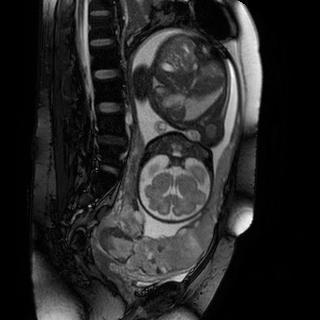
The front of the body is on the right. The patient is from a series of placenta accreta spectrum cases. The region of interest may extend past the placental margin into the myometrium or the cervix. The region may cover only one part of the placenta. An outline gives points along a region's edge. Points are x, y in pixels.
Sagittal MRI of a pregnant patient, balanced steady-state free precession.
- The placenta accreta region of interest takes up about 7% of the picture's area.
Position of the placenta accreta region of interest: outline 137,127 129,167 112,207 94,229 95,243 119,271 139,279 154,281 189,270 209,248 230,165 232,141 223,152 215,176 213,194 202,213 195,221 169,238 149,239 142,234 140,214 135,201 135,181 142,141.